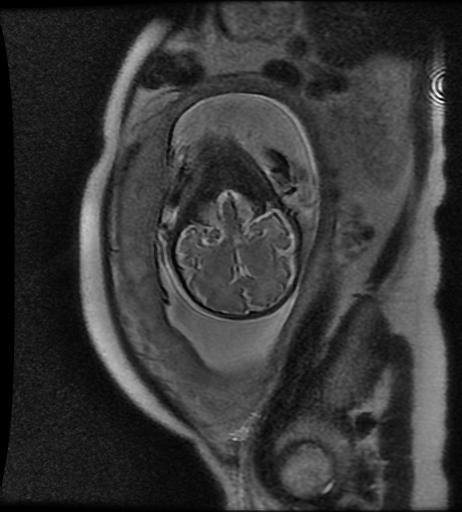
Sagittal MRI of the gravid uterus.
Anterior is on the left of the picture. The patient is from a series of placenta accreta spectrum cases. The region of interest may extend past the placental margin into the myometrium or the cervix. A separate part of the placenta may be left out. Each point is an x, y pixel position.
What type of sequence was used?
Single-shot TSE.
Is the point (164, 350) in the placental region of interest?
Yes, it is inside.
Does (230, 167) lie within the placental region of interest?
No.